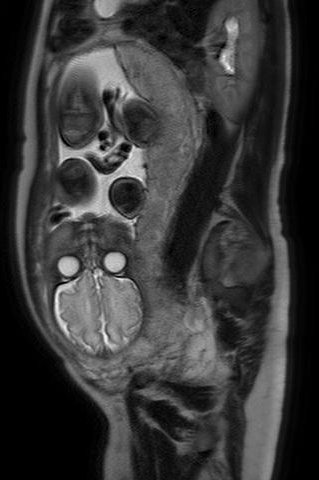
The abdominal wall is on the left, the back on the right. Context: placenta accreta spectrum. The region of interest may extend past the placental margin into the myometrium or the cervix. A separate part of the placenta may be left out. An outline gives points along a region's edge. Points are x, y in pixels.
MRI of the pelvis in pregnancy, sagittal plane, single-shot TSE.
At its thickest the placenta accreta region of interest measures about 15% of its long extent. From top to bottom the region covers roughly 70% of the picture.
Placenta accreta region of interest: outline (132, 35) (164, 54) (190, 89) (203, 123) (192, 171) (168, 229) (164, 261) (183, 319) (178, 351) (169, 366) (108, 379) (89, 370) (80, 352) (98, 358) (122, 356) (144, 334) (148, 303) (138, 264) (139, 223) (149, 196) (151, 154) (160, 141) (162, 126) (160, 108) (146, 100) (129, 77) (119, 51) (124, 39).